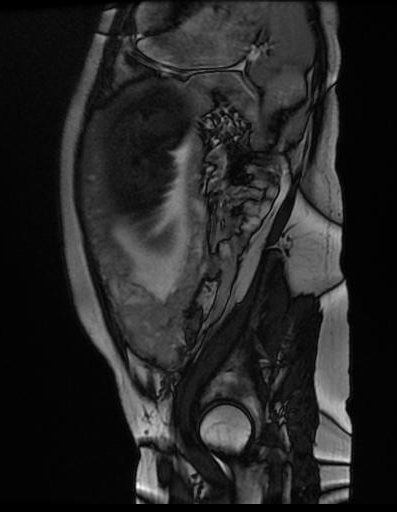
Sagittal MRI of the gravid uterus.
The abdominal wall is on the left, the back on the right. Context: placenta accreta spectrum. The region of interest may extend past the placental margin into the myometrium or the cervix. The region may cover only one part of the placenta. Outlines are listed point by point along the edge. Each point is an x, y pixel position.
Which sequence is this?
BTFE (balanced gradient echo).
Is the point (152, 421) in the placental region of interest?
No.
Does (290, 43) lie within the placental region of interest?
No, it lies outside the region.
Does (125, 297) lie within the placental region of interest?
Yes, it lies within the region.
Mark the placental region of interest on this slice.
Placental region of interest: outline 101,108 101,179 114,210 107,227 123,245 129,278 138,281 156,301 168,301 184,265 188,248 187,157 198,135 206,262 202,279 183,309 180,331 185,346 182,362 175,369 159,368 134,354 101,292 89,245 83,190 87,142.